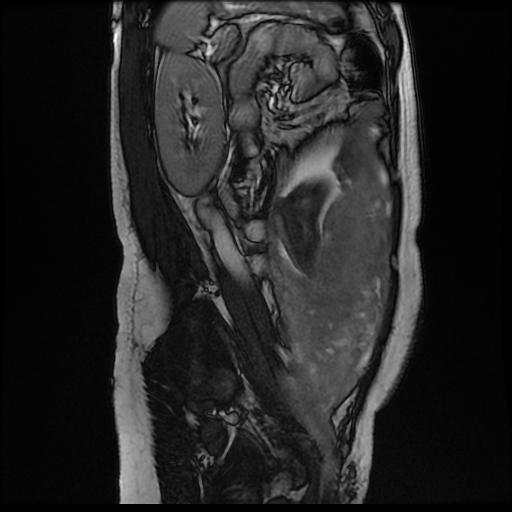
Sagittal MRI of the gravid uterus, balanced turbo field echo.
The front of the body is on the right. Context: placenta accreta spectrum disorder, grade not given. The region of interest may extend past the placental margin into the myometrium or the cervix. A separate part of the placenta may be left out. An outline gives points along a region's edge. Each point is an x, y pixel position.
{"region of interest for placenta accreta": "outline (358, 187) (342, 191) (328, 228) (325, 264) (316, 289) (297, 275) (272, 239) (282, 311) (294, 352) (301, 368) (321, 382) (340, 382) (359, 368) (372, 351) (386, 311) (391, 270) (387, 214) (379, 197)"}
The region fills about 5% of the picture. It spans about 40% of the picture's height.